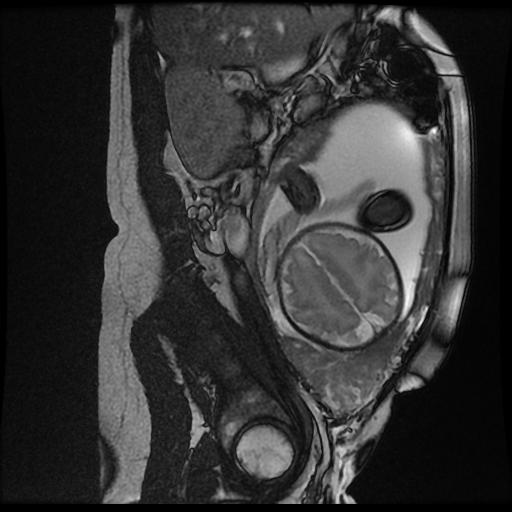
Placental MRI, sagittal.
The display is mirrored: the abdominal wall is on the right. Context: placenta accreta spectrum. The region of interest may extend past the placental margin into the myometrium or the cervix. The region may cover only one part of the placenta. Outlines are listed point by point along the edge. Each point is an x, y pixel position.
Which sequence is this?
BTFE (balanced gradient echo).
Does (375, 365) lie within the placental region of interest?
Yes, it lies within the region.
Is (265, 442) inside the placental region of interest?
No, it is outside.
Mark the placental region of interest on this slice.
Placental region of interest: outline 438,213 431,222 412,311 393,332 376,344 348,354 324,353 294,338 278,338 300,381 341,420 352,417 394,373 426,315 437,280 443,239.